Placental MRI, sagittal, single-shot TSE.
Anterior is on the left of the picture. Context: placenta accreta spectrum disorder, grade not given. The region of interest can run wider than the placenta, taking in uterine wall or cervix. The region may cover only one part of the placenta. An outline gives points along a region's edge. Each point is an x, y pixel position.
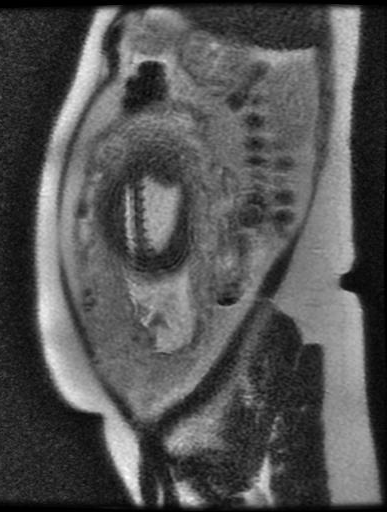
The region of interest for placenta accreta spans about 30% of the picture's height. It takes up about 5% of the picture's area.
Region of interest for placenta accreta: outline 113,255 134,327 150,333 156,354 175,355 201,326 203,358 193,384 176,405 149,419 124,397 93,350 82,304 84,268.